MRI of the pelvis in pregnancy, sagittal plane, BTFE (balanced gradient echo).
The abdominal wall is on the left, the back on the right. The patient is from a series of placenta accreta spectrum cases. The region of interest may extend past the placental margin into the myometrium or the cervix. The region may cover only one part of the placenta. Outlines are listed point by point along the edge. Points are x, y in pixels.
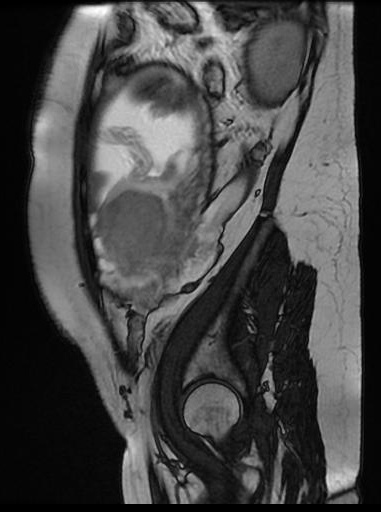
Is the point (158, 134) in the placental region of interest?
No, it lies outside the region.
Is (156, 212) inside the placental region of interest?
Yes.
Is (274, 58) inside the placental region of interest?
No, it is outside.
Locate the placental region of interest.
Placental region of interest: outline 193,147 207,156 211,182 191,222 173,287 147,311 126,307 103,278 94,211 123,179 157,178.